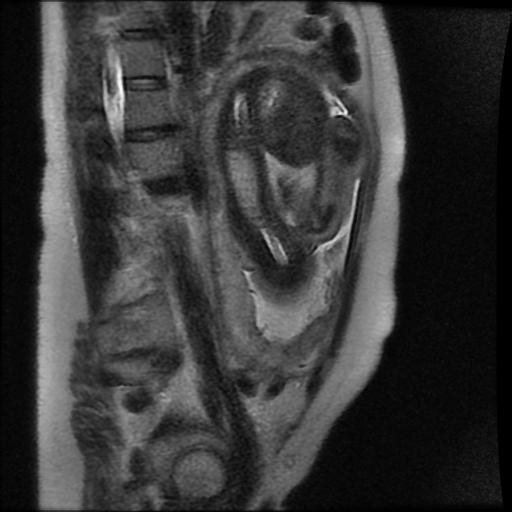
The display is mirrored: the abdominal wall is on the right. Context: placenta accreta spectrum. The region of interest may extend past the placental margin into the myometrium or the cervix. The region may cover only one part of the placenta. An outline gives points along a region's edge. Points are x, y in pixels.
Sagittal MRI of a pregnant patient, single-shot turbo spin echo (ssh-TSE).
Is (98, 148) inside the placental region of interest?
No, it is outside.
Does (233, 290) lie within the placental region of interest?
Yes.
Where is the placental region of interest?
Placental region of interest: outline 215,98 203,114 202,146 215,274 227,332 250,362 275,373 306,375 329,347 333,310 327,319 317,318 290,344 268,343 253,328 253,306 243,272 220,225 221,182 212,135 221,99.